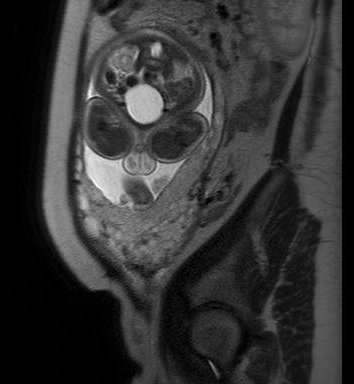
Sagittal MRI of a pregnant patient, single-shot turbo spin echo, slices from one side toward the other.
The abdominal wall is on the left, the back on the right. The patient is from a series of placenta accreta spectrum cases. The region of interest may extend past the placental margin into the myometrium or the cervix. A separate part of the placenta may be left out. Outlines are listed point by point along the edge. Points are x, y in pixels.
Image 1: placenta accreta region of interest, outline 211,131 217,145 204,172 197,218 175,254 156,272 118,259 89,234 77,211 78,169 119,209 140,210 160,196.
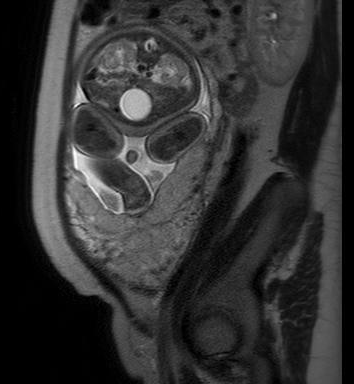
Image 2: region of interest, outline 218,128 195,231 157,287 142,289 122,282 88,256 66,222 63,186 68,167 104,207 140,216 155,202 182,157 201,147.
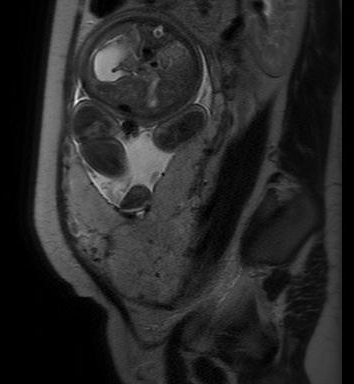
Image 3: region of interest, outline 214,114 220,118 201,176 188,263 165,307 136,300 111,286 73,242 62,178 69,141 107,203 127,218 142,221 170,164.
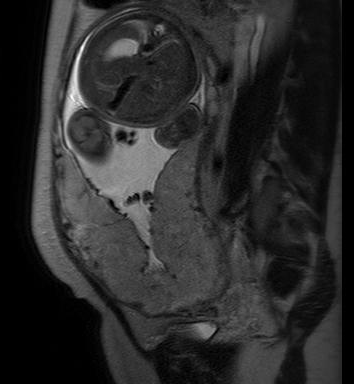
Image 4: region of interest, outline 199,139 201,205 229,264 227,286 206,309 144,315 96,282 74,258 60,223 57,157 63,149 69,152 96,197 106,199 130,221 146,249 142,269 154,275 166,271 152,244 156,187 168,159.
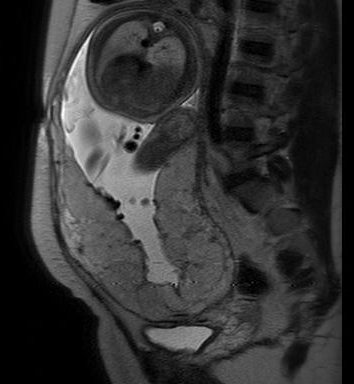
Image 5: region of interest, outline 201,136 197,162 201,191 229,246 231,270 224,298 250,299 257,309 255,327 230,329 138,316 75,260 56,219 54,160 60,144 130,233 130,242 140,250 143,282 176,289 183,273 165,255 154,193 163,165.
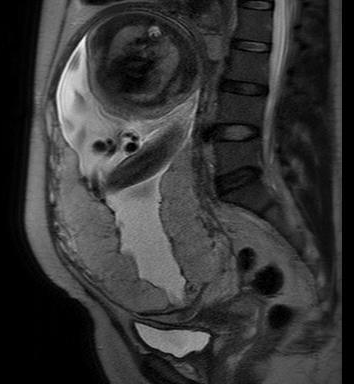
Image 6: region of interest, outline 59,133 77,155 81,181 114,216 119,251 138,278 163,290 172,306 187,304 189,295 164,222 161,181 194,136 205,202 229,239 243,294 262,312 250,336 240,335 233,325 159,322 131,313 87,281 61,250 53,220 48,177.
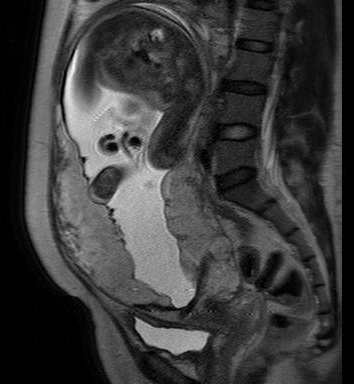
Image 7: region of interest, outline 59,116 87,179 86,195 107,209 130,257 132,277 149,287 151,295 166,296 175,307 186,306 199,284 181,263 179,241 167,221 162,183 197,150 199,173 229,242 236,272 265,305 260,328 244,336 228,336 147,316 112,298 81,273 61,244 53,218 52,155.
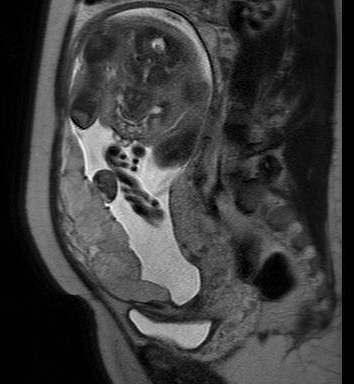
Image 8: region of interest, outline 69,131 82,157 84,175 110,217 124,228 127,239 124,246 137,260 138,279 161,285 170,302 179,307 196,296 201,280 199,268 180,251 169,192 172,183 184,173 195,171 206,206 230,246 236,278 259,295 259,300 246,314 236,318 191,319 166,315 108,292 83,271 64,238 57,203 62,150.
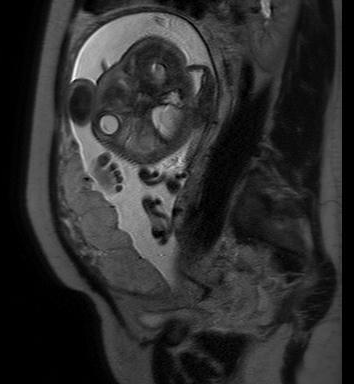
Image 9: region of interest, outline 69,131 74,134 88,187 108,202 116,220 113,227 129,236 132,250 157,272 170,290 169,296 111,285 86,264 61,230 56,205 55,161 58,142.
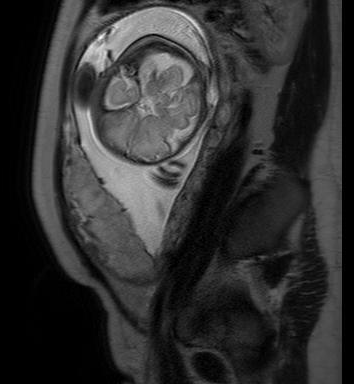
Image 10: region of interest, outline 74,143 95,182 120,205 141,251 150,254 156,265 153,278 134,283 108,272 70,223 61,194 60,166.
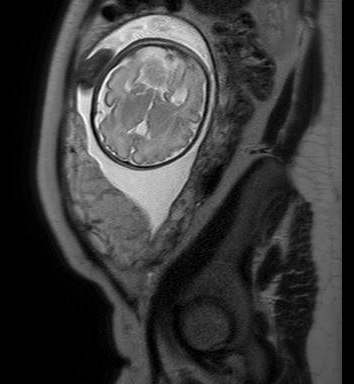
Image 11: region of interest, outline 73,114 82,117 86,153 99,165 100,175 149,219 149,239 157,259 153,265 112,261 89,241 66,191 65,121.
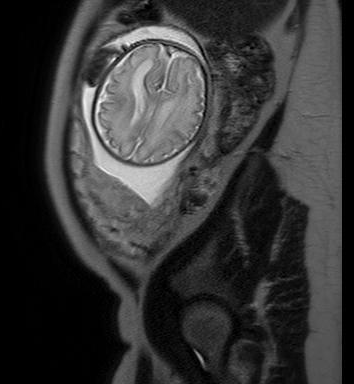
Image 12: region of interest, outline 93,166 148,203 151,231 135,244 115,243 87,215 75,192 75,178 83,168.